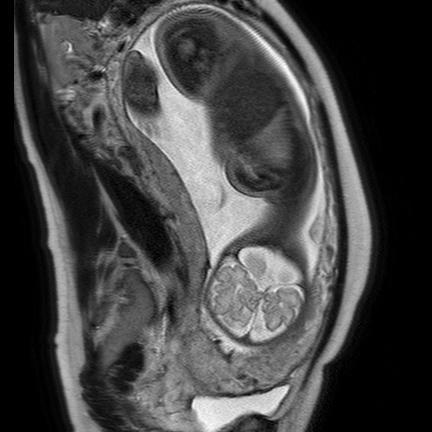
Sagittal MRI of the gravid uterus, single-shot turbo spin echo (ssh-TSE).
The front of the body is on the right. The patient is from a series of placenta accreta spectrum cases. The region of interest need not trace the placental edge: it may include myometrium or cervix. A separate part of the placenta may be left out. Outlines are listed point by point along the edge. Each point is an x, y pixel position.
The placental region of interest fills about 8% of the picture.
Position of the placental region of interest: outline (128, 128) (126, 139) (140, 162) (141, 177) (162, 210) (186, 268) (177, 324) (160, 370) (162, 392) (173, 398) (239, 393) (268, 388) (286, 380) (319, 332) (334, 282) (331, 257) (326, 250) (317, 264) (315, 281) (296, 327) (283, 339) (251, 356) (221, 353) (196, 326) (200, 285) (208, 262) (187, 190) (166, 157).